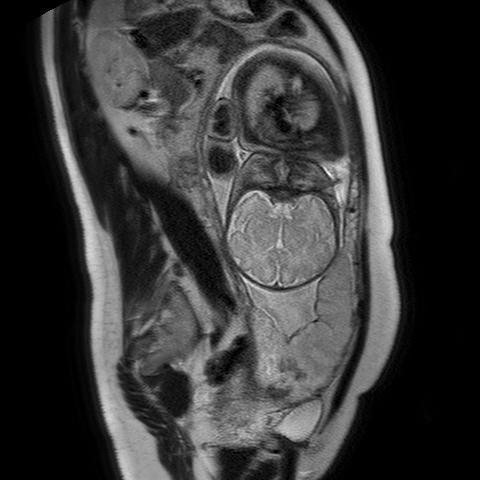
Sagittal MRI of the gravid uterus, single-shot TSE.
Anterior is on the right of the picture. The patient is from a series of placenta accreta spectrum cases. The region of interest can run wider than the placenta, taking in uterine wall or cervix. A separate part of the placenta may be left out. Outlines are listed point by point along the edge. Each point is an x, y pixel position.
Measurements: The region of interest for placenta accreta spans about 30% of the picture's height.
Position of the region of interest for placenta accreta: outline 346,250 317,287 319,318 291,340 250,304 248,326 256,342 252,381 260,396 301,403 324,390 341,363 359,306 358,263.